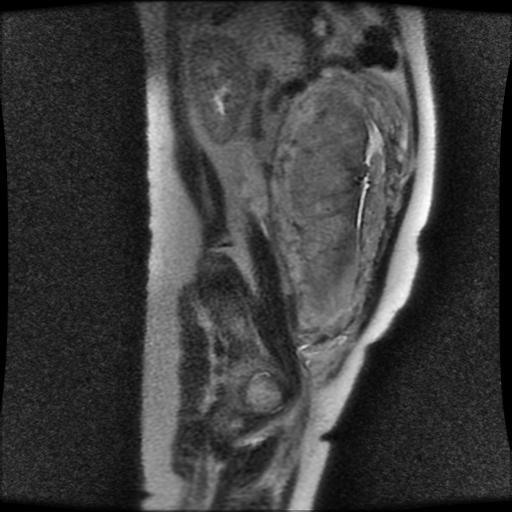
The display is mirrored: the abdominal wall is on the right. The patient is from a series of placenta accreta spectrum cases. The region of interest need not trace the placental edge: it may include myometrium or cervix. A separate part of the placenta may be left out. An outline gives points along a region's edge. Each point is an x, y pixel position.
Placental MRI, sagittal, single-shot turbo spin echo (ssh-TSE).
Position of the placenta accreta region of interest: outline 353,69 328,73 361,97 387,147 385,161 377,151 371,160 360,271 353,223 364,127 352,98 335,84 308,82 287,107 273,163 272,221 298,343 305,347 362,323 406,175 410,133 403,104 388,85.
Measurements: The region is at most about 30% as thick as it is long. It fills about 10% of the picture.